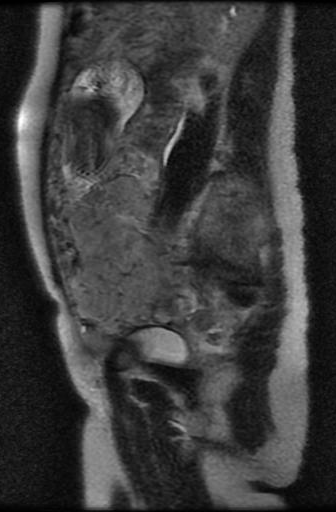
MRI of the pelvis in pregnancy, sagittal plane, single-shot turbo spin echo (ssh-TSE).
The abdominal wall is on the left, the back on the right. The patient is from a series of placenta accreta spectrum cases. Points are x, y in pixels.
Maternal bowel: (179, 55).
Placenta: (129, 190) and (165, 299).
Gluteal muscle: (255, 359).
Subcutaneous fat: (282, 398) and (275, 456).